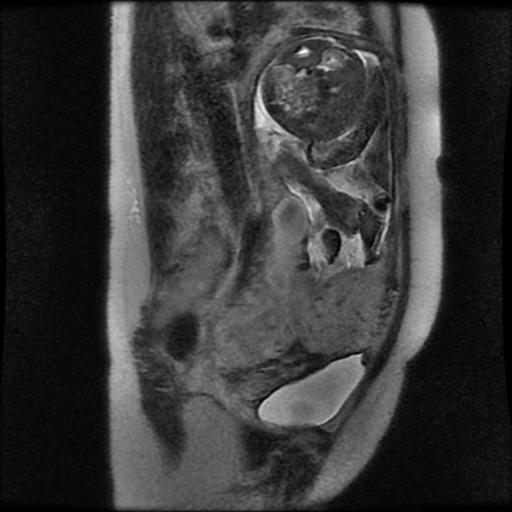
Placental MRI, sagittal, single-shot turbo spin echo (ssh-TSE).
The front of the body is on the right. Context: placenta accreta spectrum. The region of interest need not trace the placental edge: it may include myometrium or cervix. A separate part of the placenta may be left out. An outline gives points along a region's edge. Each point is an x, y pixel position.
Measurements: At its thickest the placenta accreta region of interest measures about 50% of its long extent. From top to bottom the region covers roughly 45% of the picture.
Position of the placenta accreta region of interest: outline (259, 167) (258, 235) (214, 333) (225, 385) (247, 400) (331, 360) (360, 354) (387, 314) (395, 281) (395, 265) (385, 263) (322, 282) (308, 266) (306, 206) (275, 173).